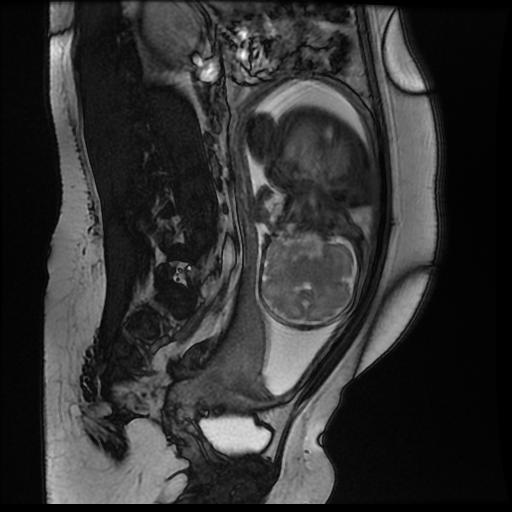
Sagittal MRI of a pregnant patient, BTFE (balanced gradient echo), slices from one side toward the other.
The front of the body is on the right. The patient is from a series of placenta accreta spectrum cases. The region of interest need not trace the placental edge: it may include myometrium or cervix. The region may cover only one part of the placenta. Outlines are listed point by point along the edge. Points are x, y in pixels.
Image 1: placental region of interest, outline 253,227 244,241 243,272 230,323 199,375 252,398 273,398 261,390 260,382 260,321 251,297 257,239.
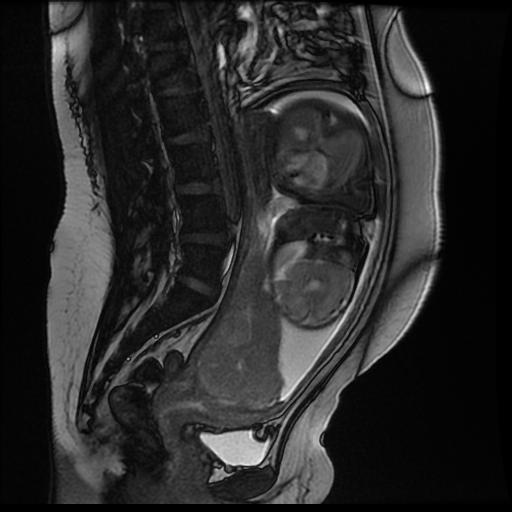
Image 2: region of interest, outline 243,227 231,283 185,372 152,394 160,425 239,427 279,414 278,313 263,292 256,235.
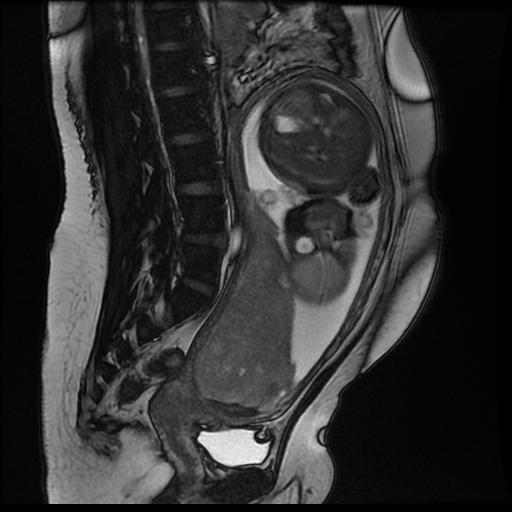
Image 3: region of interest, outline 254,207 244,215 223,295 181,371 151,399 150,415 162,434 271,418 292,398 291,289 275,225.
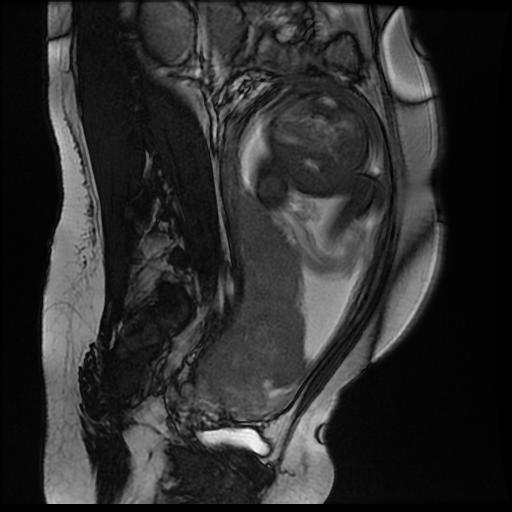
Image 4: region of interest, outline 221,177 237,296 231,321 194,372 198,403 216,420 260,421 291,407 307,375 305,319 291,306 298,283 295,255 271,214.
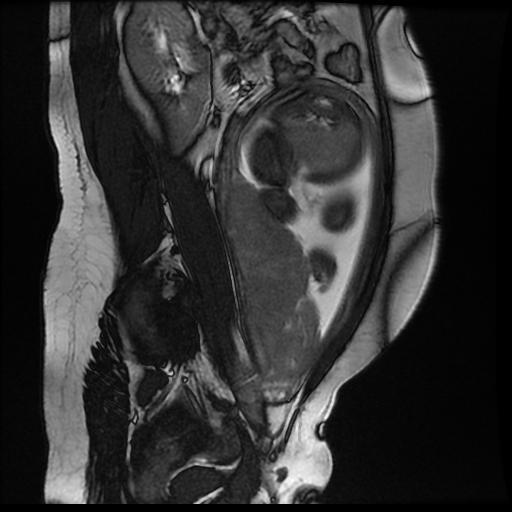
Image 5: region of interest, outline 226,165 217,168 215,206 246,339 259,389 269,402 282,403 294,397 318,354 313,301 302,291 307,270 288,229.
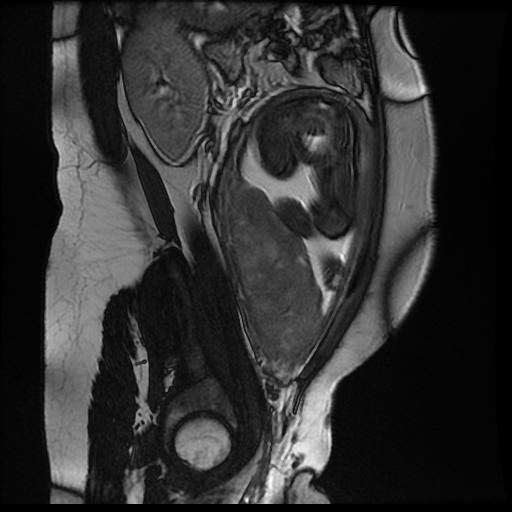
Image 6: region of interest, outline 226,171 216,174 212,201 226,265 259,364 285,383 324,335 320,292 301,241 277,219 264,193.
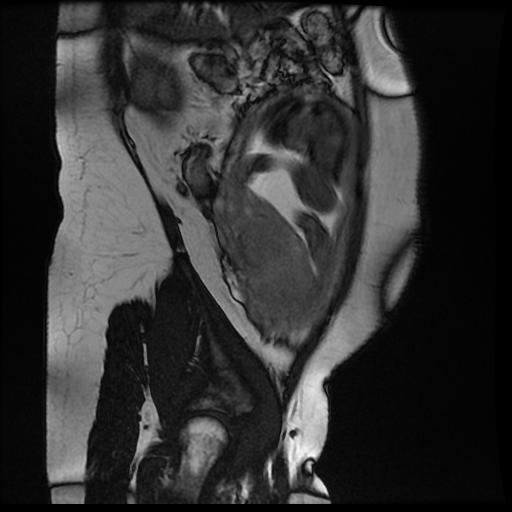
Image 7: region of interest, outline 220,177 212,203 214,228 249,318 267,339 292,348 316,327 326,311 326,298 315,286 304,248 285,219 247,189.